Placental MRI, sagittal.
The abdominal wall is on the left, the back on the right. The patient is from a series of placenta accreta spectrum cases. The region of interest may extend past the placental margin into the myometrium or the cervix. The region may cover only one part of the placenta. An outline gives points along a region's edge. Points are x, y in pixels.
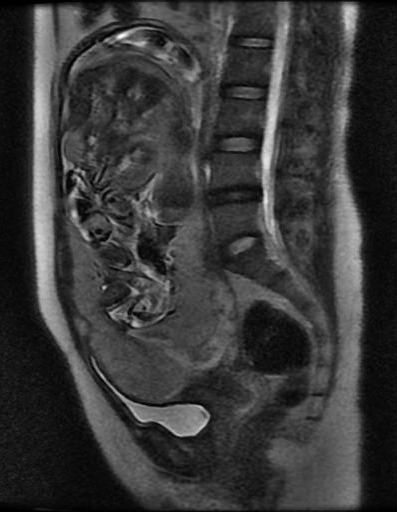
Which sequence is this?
Single-shot TSE.
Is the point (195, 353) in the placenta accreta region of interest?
Yes, it lies within the region.
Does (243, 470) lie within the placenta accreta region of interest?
No, it lies outside the region.
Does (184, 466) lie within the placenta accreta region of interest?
No, it is outside.
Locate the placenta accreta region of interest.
Placenta accreta region of interest: outline (201, 191) (218, 275) (236, 307) (235, 359) (268, 384) (268, 397) (252, 414) (217, 416) (198, 404) (131, 400) (93, 357) (68, 299) (61, 262) (64, 212) (91, 252) (106, 317) (125, 331) (164, 318) (172, 299) (172, 241).